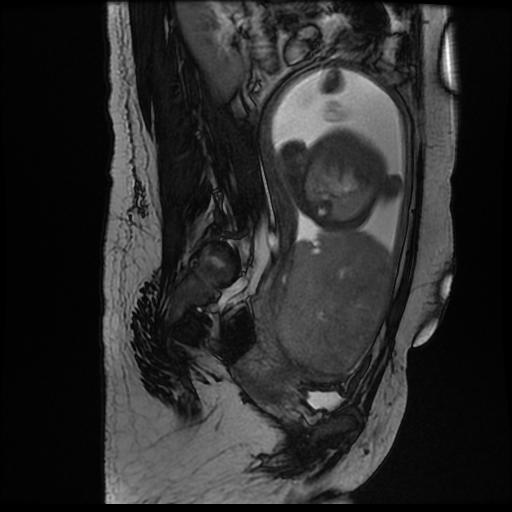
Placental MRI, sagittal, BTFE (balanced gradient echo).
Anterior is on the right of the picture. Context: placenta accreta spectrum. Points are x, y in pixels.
{"amniotic fluid": "(366, 108)", "subcutaneous fat": "(434, 110) and (143, 254)", "fetal brain": "(325, 184)", "placenta": "(369, 261)", "gluteal muscle": "(160, 340)"}